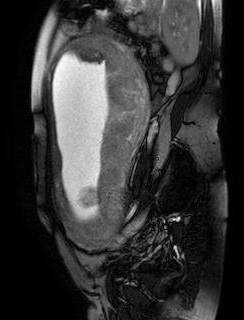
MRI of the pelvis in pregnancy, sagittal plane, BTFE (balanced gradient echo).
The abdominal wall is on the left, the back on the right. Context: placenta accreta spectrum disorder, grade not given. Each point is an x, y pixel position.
Position of the paraspinal muscle: (207, 25).
Position of the amniotic fluid: (70, 73), (94, 102), (75, 125) and (73, 172).
Position of the placenta: (130, 99).
Position of the gluteal muscle: (196, 135).